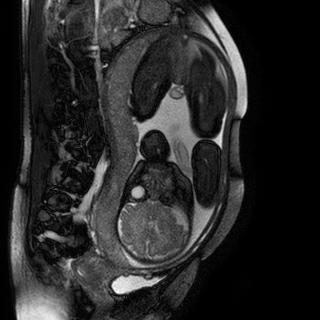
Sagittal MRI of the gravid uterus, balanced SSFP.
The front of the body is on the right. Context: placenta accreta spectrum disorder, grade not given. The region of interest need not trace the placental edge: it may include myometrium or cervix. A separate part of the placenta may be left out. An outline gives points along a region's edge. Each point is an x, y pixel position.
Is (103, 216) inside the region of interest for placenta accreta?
Yes, it is inside.
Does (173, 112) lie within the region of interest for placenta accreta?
No, it is outside.
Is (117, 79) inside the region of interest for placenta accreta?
Yes, it lies within the region.
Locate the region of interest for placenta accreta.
Region of interest for placenta accreta: outline (156, 27) (132, 35) (122, 43) (115, 50) (107, 71) (103, 99) (110, 162) (98, 197) (92, 201) (90, 218) (90, 225) (97, 236) (97, 245) (104, 254) (89, 253) (77, 260) (74, 267) (83, 283) (103, 286) (117, 276) (123, 273) (125, 276) (131, 272) (113, 231) (114, 214) (136, 141) (136, 131) (129, 122) (125, 98) (137, 56) (154, 38).